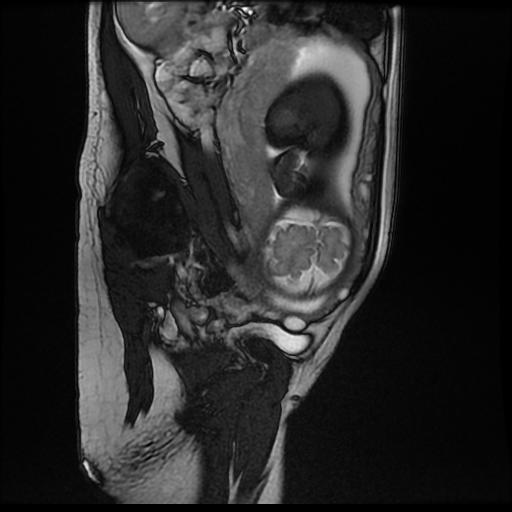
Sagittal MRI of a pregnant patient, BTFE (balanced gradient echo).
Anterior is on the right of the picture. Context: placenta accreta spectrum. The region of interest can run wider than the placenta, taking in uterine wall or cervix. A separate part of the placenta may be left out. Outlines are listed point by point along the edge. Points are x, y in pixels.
- The placental region of interest takes up about 3% of the picture's area.
Position of the placental region of interest: outline (289, 32) (262, 45) (244, 63) (215, 113) (222, 156) (240, 217) (241, 235) (247, 246) (242, 266) (249, 276) (258, 275) (257, 238) (273, 206) (272, 188) (264, 167) (261, 125) (266, 107) (297, 58) (302, 44) (294, 33).